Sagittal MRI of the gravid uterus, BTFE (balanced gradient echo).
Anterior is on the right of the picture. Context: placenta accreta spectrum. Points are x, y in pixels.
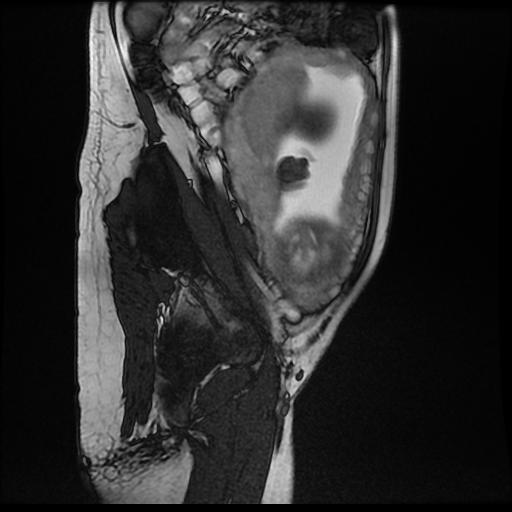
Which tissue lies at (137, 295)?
Gluteal muscle.
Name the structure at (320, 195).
Amniotic fluid.
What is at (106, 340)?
Subcutaneous fat.
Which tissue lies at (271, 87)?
Placenta.
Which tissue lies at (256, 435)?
Hip or thigh muscle.